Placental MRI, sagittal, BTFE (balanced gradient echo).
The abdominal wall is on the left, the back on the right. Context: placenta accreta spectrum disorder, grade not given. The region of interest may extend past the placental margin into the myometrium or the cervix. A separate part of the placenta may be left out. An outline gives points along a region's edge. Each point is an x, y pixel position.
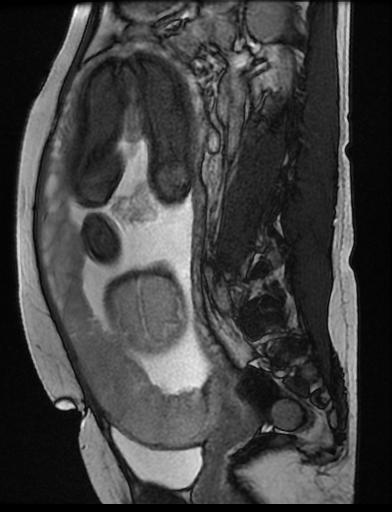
Position of the placenta accreta region of interest: outline 78,229 83,251 81,284 93,318 139,365 154,389 167,396 188,395 219,369 234,369 232,391 251,403 257,422 233,448 222,450 203,442 157,448 142,444 107,421 71,351 49,287 50,257 64,237.
The region spans about 45% of the picture's height.